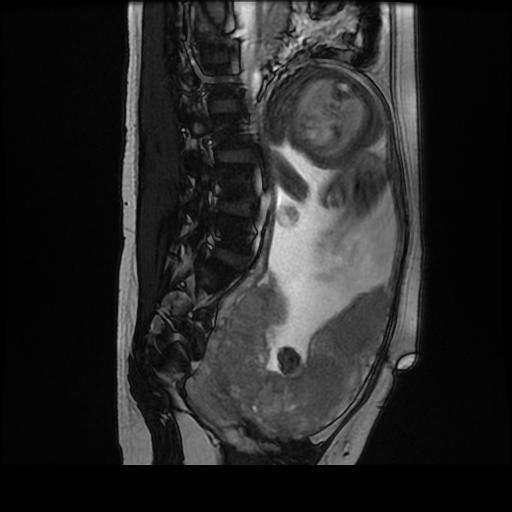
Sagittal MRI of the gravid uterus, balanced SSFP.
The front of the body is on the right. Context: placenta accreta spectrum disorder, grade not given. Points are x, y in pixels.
Position of the fetal brain: (348, 114).
Position of the fetal limb: (339, 193).
Position of the amniotic fluid: (351, 255), (293, 256) and (311, 300).
Position of the placenta: (355, 331).
Position of the gluteal muscle: (166, 440).